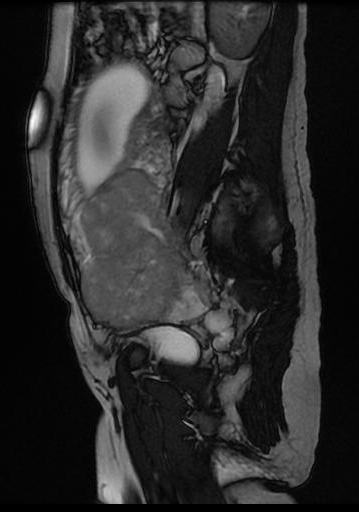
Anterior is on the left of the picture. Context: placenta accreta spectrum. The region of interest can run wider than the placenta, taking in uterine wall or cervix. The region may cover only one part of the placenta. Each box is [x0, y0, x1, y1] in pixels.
MRI of the pelvis in pregnancy, sagittal plane, balanced SSFP.
From top to bottom the region of interest for placenta accreta covers roughly 35% of the picture.
Region of interest for placenta accreta: box [65, 166, 206, 333].